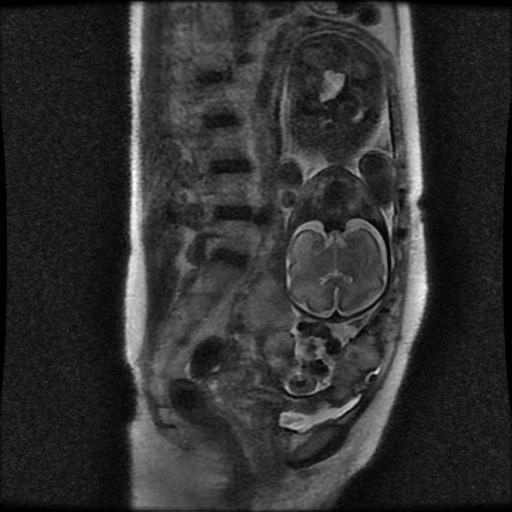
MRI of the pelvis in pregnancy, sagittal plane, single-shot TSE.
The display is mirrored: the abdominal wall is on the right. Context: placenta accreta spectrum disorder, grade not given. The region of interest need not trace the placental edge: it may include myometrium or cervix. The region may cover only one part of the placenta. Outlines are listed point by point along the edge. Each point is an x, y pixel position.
The placenta accreta region of interest fills about 6% of the picture.
Position of the placenta accreta region of interest: outline 276,204 256,245 225,334 225,362 218,383 242,415 263,416 292,408 307,414 325,401 343,406 364,388 362,379 376,368 397,309 400,255 394,243 384,298 340,357 327,390 291,396 283,376 298,360 289,327 292,315 282,288 283,218.